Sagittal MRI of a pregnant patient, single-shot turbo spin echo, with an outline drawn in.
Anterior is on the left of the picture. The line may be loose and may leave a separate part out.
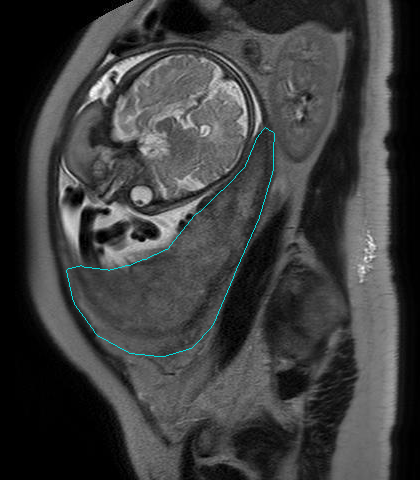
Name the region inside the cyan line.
The placental region of interest. It fills about 9% of the picture. It spans about 45% of the picture's height.